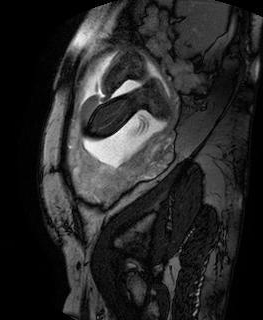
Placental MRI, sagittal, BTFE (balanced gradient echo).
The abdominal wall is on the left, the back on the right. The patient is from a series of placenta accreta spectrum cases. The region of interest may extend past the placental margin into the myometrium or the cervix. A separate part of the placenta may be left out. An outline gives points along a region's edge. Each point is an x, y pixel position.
The placental region of interest is at most about 35% as thick as it is long. It takes up about 4% of the picture's area.
{"placental region of interest": "outline (169, 127) (154, 147) (145, 173) (108, 209) (87, 202) (75, 192) (67, 156) (76, 143) (95, 160) (114, 168) (134, 156) (152, 135)"}